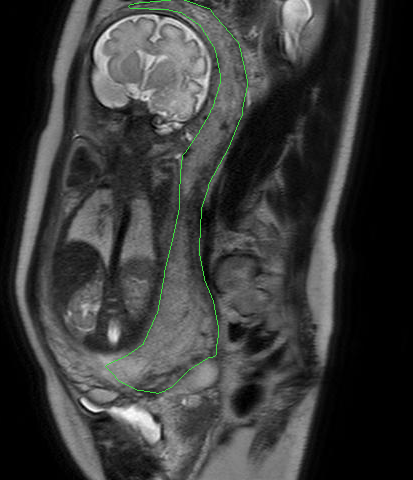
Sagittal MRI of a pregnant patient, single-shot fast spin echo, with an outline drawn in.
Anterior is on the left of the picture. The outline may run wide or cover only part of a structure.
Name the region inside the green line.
The region of interest for placenta accreta. It spans about 80% of the picture's height.